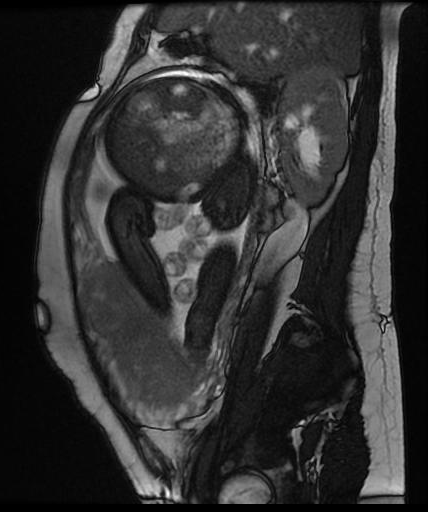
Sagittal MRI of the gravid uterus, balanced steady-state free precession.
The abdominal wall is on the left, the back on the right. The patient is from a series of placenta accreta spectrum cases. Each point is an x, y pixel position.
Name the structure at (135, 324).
Placenta.
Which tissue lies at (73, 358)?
Subcutaneous fat.
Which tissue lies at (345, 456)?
Gluteal muscle.
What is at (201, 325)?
Fetal limb.